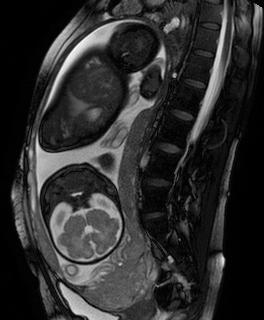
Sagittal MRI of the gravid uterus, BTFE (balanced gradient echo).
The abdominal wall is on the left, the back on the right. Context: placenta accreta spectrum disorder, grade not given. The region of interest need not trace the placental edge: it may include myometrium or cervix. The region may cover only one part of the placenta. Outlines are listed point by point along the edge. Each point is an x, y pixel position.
The placenta accreta region of interest fills about 7% of the picture. It spans about 65% of the picture's height.
Placenta accreta region of interest: outline 152,110 154,113 141,145 136,168 136,198 139,229 156,254 159,267 153,290 155,316 129,319 123,314 93,305 63,284 40,252 31,212 33,198 36,198 37,220 70,286 76,290 88,291 114,277 129,256 134,234 134,225 125,215 119,197 118,169 137,119.